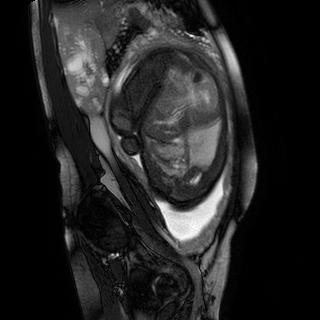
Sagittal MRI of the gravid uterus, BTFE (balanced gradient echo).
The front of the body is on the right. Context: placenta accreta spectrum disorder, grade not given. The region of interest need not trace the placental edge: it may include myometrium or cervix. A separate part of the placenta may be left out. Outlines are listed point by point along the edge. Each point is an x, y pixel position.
Position of the placenta accreta region of interest: outline 232,150 225,175 224,196 218,204 217,215 209,223 202,234 186,242 177,241 186,253 193,253 204,249 211,240 230,191.
- The region fills about 1% of the picture.
- At its thickest the region measures about 15% of its long extent.